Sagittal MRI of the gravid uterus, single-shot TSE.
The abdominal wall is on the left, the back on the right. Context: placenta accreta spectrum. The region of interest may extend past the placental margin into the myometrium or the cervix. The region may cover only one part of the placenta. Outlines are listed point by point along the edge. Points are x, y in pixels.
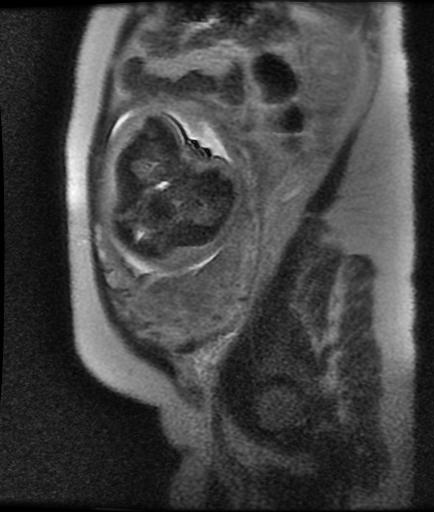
Position of the placenta accreta region of interest: outline (256, 192) (262, 236) (254, 276) (226, 333) (188, 350) (144, 342) (120, 320) (104, 288) (96, 212) (116, 256) (134, 274) (165, 279) (214, 258).
- The region fills about 5% of the picture.
- From top to bottom the region covers roughly 30% of the picture.